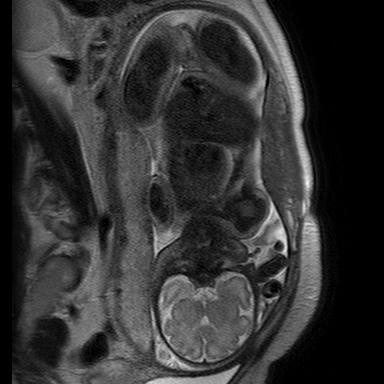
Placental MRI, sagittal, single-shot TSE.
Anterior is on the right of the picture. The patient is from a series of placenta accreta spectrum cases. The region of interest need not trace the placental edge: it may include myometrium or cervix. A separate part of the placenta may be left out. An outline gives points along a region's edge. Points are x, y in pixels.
Position of the region of interest for placenta accreta: outline 109,115 106,153 117,234 106,310 114,325 118,355 83,380 140,383 155,372 149,303 152,239 143,193 145,154 143,142.
Measurements: The region takes up about 7% of the picture's area. It is at most about 15% as thick as it is long.